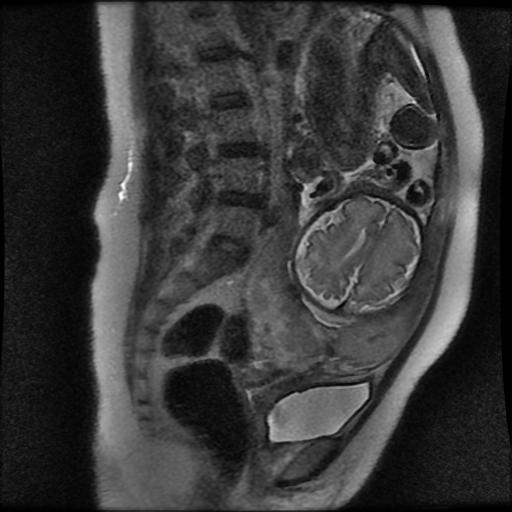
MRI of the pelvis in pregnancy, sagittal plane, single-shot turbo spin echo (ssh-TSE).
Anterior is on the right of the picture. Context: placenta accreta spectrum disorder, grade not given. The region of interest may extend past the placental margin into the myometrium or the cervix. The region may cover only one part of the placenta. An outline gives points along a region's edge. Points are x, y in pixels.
Position of the placenta accreta region of interest: outline 273,164 264,236 244,283 256,362 239,366 238,380 253,406 313,376 352,376 382,362 400,344 427,296 444,221 442,200 432,218 430,243 414,283 391,309 364,321 327,325 312,318 294,294 286,266 296,205 291,184.
- The region spans about 45% of the picture's height.